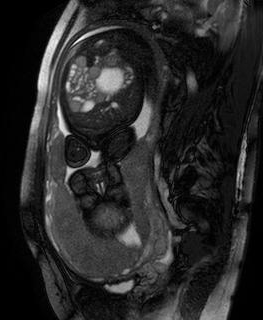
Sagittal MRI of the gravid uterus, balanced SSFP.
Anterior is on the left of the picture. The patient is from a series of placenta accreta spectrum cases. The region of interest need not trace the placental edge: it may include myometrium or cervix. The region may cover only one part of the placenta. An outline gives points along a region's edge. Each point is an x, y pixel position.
From top to bottom the placenta accreta region of interest covers roughly 45% of the picture. It fills about 10% of the picture.
{"placenta accreta region of interest": "outline (59, 133) (64, 150) (64, 188) (81, 215) (84, 229) (137, 251) (143, 243) (123, 163) (145, 138) (152, 138) (152, 172) (167, 227) (166, 247) (159, 258) (130, 272) (93, 280) (59, 257) (48, 239) (43, 204) (46, 154) (50, 141)"}